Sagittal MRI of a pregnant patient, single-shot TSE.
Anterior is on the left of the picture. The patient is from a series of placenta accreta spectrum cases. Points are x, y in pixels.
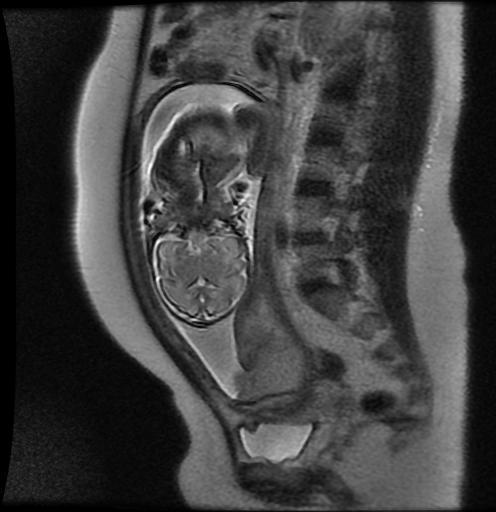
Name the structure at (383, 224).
Paraspinal muscle.
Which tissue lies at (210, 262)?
Fetal brain.
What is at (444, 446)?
Subcutaneous fat.